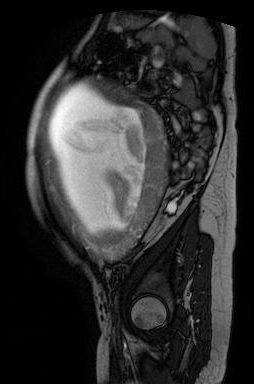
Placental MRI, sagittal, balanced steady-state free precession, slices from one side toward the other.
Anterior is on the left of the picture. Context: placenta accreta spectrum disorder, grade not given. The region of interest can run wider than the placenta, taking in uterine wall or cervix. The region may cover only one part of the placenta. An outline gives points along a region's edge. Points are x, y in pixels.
Image 1: region of interest for placenta accreta, outline 150,106 161,118 167,147 167,181 152,216 136,243 118,258 101,258 82,241 79,221 93,235 105,231 124,231 131,222 144,196 143,113.
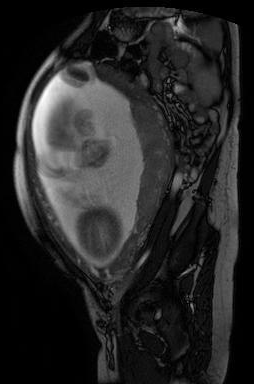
Image 2: region of interest, outline 146,97 156,98 167,117 174,139 173,168 166,192 139,247 117,275 98,280 89,272 100,271 112,263 136,228 145,158 130,104 134,98.
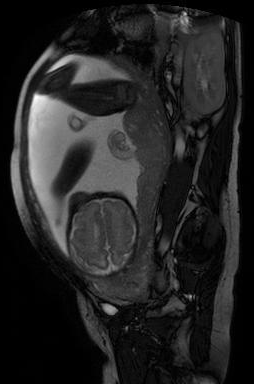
Image 3: region of interest, outline 148,81 165,109 173,145 157,206 147,301 121,307 88,292 84,278 112,276 136,261 142,170 139,145 128,134 123,118 141,99.
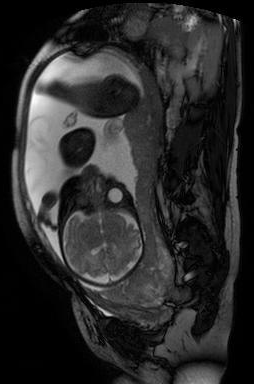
Image 4: region of interest, outline 152,92 159,94 162,112 162,153 153,193 174,269 162,299 167,308 165,318 155,324 116,314 83,292 84,289 92,293 103,292 125,281 139,266 147,248 145,223 137,206 137,165 128,141 125,118 145,95.
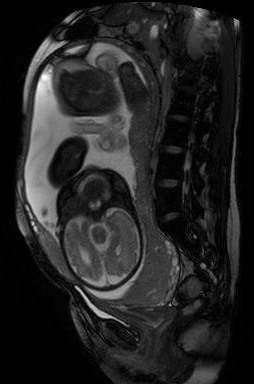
Image 5: region of interest, outline 42,229 51,235 65,260 68,270 77,279 79,284 65,278 54,265 42,246 39,235.
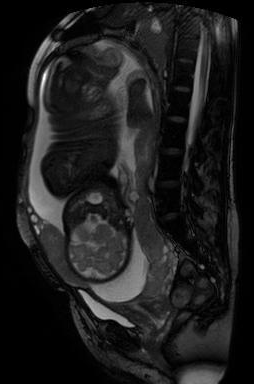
Image 6: region of interest, outline 156,116 159,122 155,170 149,188 154,216 163,234 175,245 178,261 169,299 174,311 159,327 145,330 99,302 85,289 69,284 52,267 35,234 43,226 56,226 69,272 101,300 125,303 139,295 147,280 149,258 140,243 136,226 140,191 134,143 143,127.
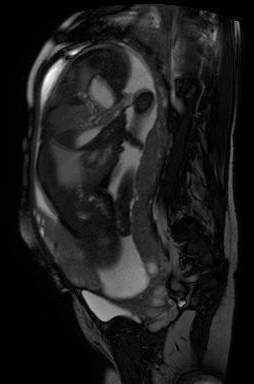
Image 7: region of interest, outline 164,109 167,118 165,156 151,197 152,222 168,260 165,285 177,310 167,324 152,327 146,317 72,281 45,245 32,208 60,226 73,240 94,271 106,297 127,301 141,295 149,286 150,276 135,247 131,223 133,203 137,200 136,173 151,130.
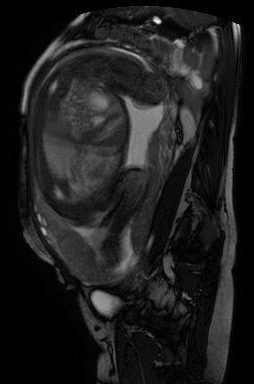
Image 8: region of interest, outline 171,111 176,123 175,147 156,200 146,246 136,268 128,279 91,286 71,271 48,242 37,219 37,197 39,193 49,209 83,239 107,269 125,274 133,260 133,225 146,205 150,191 150,143.
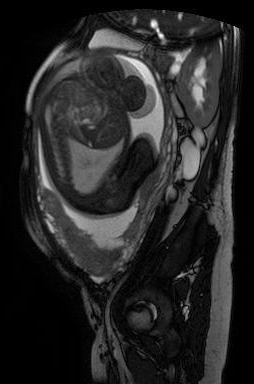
Image 9: region of interest, outline 175,125 173,169 139,248 112,277 105,282 96,281 71,261 54,239 40,212 41,192 48,188 77,228 101,249 123,248 135,218 141,187 157,167 166,139.